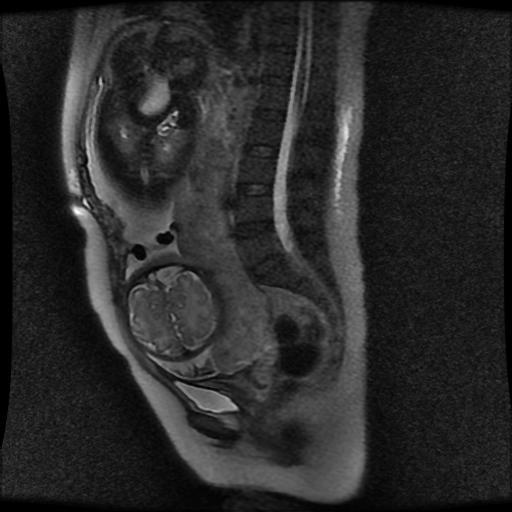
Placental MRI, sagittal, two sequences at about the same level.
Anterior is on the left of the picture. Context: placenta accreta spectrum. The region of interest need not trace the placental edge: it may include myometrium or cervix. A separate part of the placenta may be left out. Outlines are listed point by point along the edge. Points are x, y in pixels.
Image 1, single-shot fast spin echo: placental region of interest, outline 222,99 226,120 245,123 232,155 226,213 235,248 267,305 278,337 274,380 265,400 259,402 220,389 212,380 218,371 213,348 228,322 228,300 214,267 181,246 174,213 177,197 202,153 212,110.
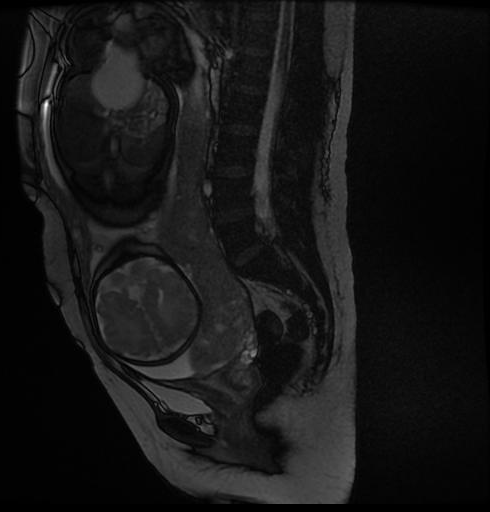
Image 2, balanced turbo field echo: region of interest, outline 203,82 211,84 214,123 203,169 202,200 225,263 247,290 257,343 252,363 262,380 249,401 236,407 217,404 162,381 194,376 190,350 198,342 206,311 194,271 164,247 158,230 180,119 189,90.